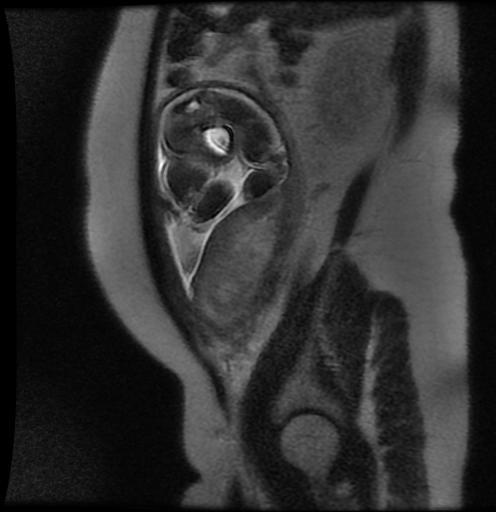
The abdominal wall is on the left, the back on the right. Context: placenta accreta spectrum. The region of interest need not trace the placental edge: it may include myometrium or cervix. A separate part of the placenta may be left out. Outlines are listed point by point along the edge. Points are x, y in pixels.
Placental MRI, sagittal, single-shot turbo spin echo.
- The placenta accreta region of interest takes up about 4% of the picture's area.
- From top to bottom the region covers roughly 30% of the picture.
Placenta accreta region of interest: outline (302, 183) (280, 280) (247, 341) (227, 341) (198, 314) (194, 299) (211, 234) (228, 218).